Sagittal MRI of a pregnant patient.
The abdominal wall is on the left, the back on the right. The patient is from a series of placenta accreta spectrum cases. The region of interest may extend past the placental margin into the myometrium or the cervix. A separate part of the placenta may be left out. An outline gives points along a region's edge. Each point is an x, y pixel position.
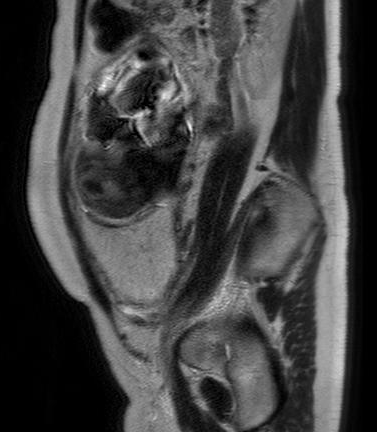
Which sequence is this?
Single-shot TSE.
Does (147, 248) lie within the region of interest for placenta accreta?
Yes, it lies within the region.
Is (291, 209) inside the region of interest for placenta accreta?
No.
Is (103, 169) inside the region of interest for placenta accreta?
No, it is outside.
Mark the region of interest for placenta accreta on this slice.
Region of interest for placenta accreta: outline 172,202 177,265 169,292 150,303 122,301 100,274 77,227 75,210 86,221 125,227.